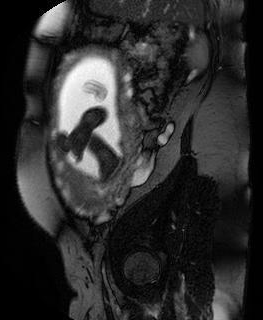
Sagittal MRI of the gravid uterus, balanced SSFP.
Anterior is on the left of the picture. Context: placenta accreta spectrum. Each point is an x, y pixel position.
Position of the amniotic fluid: (90, 71) and (109, 130).
Position of the placenta: (76, 185).
Position of the subcutaneous fat: (39, 193).
Position of the femoral head: (145, 291).